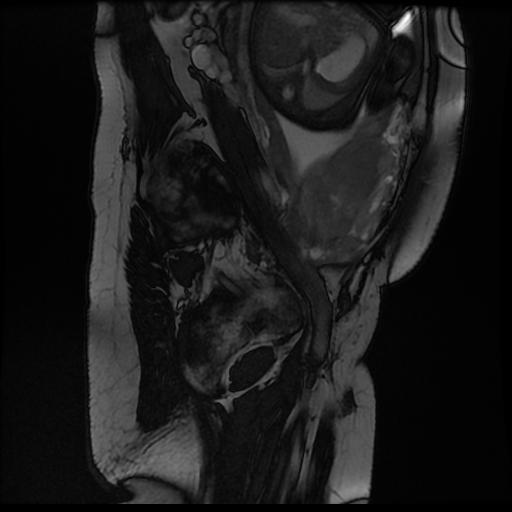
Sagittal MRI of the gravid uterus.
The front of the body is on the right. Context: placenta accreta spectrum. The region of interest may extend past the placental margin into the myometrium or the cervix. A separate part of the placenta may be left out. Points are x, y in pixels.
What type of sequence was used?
Balanced steady-state free precession.
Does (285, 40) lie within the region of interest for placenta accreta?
No.
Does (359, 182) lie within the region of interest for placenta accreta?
Yes.
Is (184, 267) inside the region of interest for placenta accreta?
No, it lies outside the region.